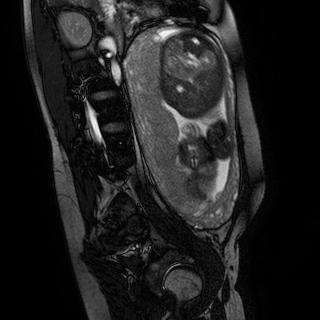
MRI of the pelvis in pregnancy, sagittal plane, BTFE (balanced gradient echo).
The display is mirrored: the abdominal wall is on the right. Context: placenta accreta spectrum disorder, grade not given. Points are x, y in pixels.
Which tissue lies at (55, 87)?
Paraspinal muscle.
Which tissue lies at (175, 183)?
Placenta.
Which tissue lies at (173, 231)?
Iliopsoas muscle.
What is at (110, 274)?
Gluteal muscle.
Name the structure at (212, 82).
Fetal trunk.